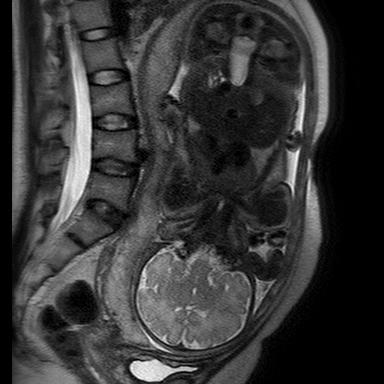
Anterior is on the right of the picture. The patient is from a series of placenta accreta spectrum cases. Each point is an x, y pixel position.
Placental MRI, sagittal, single-shot fast spin echo.
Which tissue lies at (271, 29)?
Fetal limb.
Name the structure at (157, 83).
Placenta.
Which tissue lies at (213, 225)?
Fetal face or neck.
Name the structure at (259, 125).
Fetal trunk.
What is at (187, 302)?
Fetal brain.